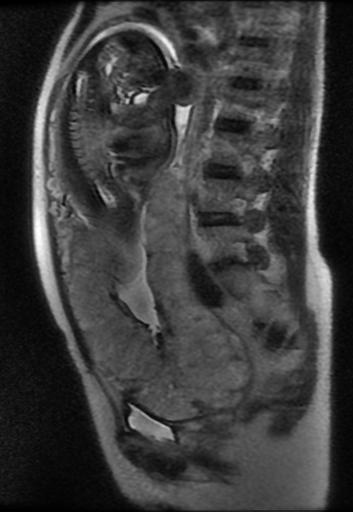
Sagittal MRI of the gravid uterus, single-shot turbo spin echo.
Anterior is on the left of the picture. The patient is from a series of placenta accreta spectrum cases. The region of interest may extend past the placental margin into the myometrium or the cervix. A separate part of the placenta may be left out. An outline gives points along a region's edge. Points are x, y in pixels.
{"placental region of interest": "outline (173, 162) (183, 172) (189, 276) (200, 302) (237, 332) (249, 352) (246, 397) (187, 424) (159, 419) (103, 374) (80, 333) (65, 274) (73, 227) (86, 226) (110, 254) (108, 286) (159, 341) (148, 204) (153, 185)"}
From top to bottom the region covers roughly 50% of the picture.